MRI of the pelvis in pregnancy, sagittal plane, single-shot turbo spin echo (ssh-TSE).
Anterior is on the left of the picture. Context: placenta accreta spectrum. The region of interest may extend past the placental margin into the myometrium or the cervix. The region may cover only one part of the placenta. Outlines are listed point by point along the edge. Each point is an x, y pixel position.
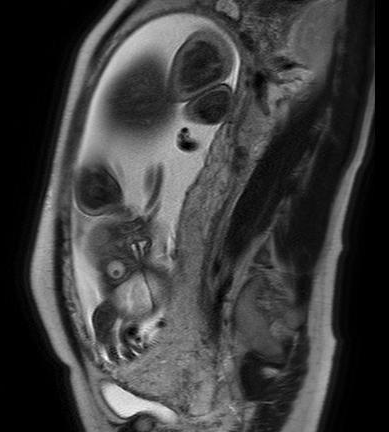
Region of interest for placenta accreta: outline (226, 124) (234, 129) (233, 178) (208, 245) (202, 302) (204, 328) (221, 364) (218, 390) (206, 411) (182, 413) (135, 393) (118, 381) (113, 369) (138, 360) (163, 332) (179, 266) (187, 193).
- The region spans about 65% of the picture's height.
- It takes up about 7% of the picture's area.